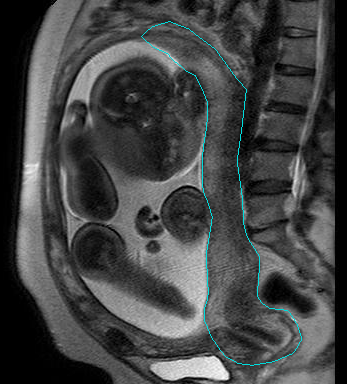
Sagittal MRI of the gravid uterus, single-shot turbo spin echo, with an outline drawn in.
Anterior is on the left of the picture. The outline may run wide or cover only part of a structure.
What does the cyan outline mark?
The placental region of interest. It is at most about 15% as thick as it is long. It spans about 90% of the picture's height.